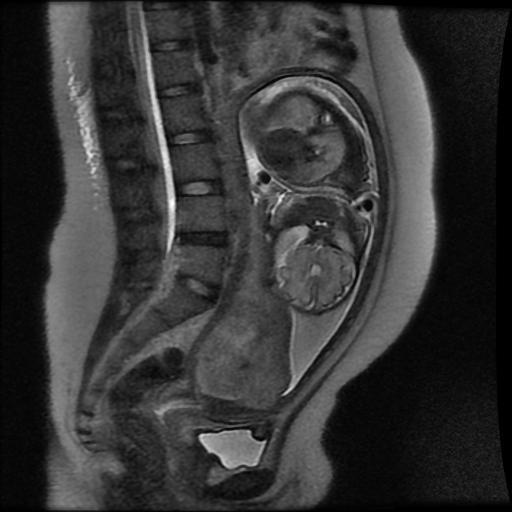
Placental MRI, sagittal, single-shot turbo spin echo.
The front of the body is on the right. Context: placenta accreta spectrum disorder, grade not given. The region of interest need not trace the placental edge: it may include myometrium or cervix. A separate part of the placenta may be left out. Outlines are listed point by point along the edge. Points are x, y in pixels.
- The region of interest for placenta accreta takes up about 6% of the picture's area.
Region of interest for placenta accreta: outline 243,198 234,206 239,242 232,279 217,312 190,351 185,375 143,398 144,412 169,440 199,424 251,421 267,413 288,385 289,322 261,288 250,203.